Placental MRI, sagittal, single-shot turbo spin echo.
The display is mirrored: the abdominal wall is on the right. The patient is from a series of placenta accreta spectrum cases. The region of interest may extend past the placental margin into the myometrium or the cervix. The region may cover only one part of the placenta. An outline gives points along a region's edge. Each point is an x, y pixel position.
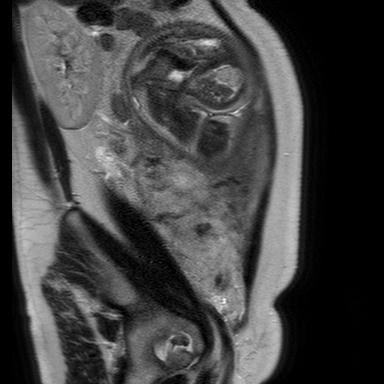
The placenta accreta region of interest spans about 35% of the picture's height.
Placenta accreta region of interest: outline 154,157 138,157 131,163 147,216 196,283 212,297 233,296 240,279 238,220 188,163.